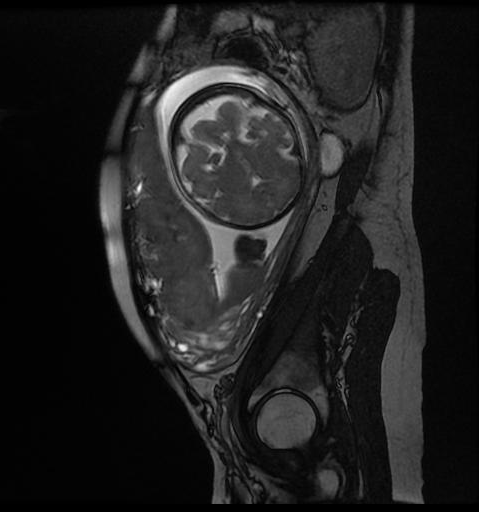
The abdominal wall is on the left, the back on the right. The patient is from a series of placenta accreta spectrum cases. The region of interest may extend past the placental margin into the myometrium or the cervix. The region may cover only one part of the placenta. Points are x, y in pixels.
Sagittal MRI of a pregnant patient.
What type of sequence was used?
Balanced steady-state free precession.
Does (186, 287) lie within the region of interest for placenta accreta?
Yes, it is inside.
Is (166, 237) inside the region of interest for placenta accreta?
Yes.
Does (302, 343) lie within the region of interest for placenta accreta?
No, it is outside.